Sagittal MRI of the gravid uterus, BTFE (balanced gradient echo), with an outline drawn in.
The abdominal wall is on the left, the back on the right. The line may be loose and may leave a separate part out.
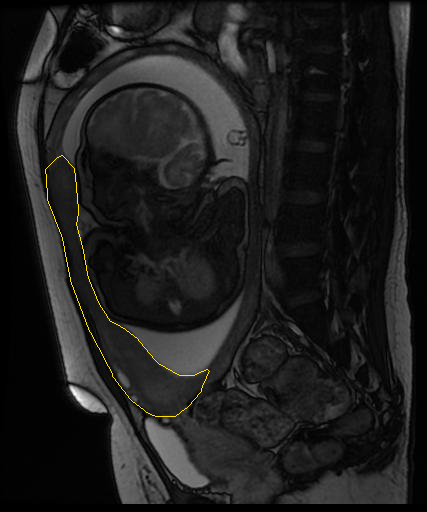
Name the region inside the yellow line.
The placental region of interest. It fills about 4% of the picture.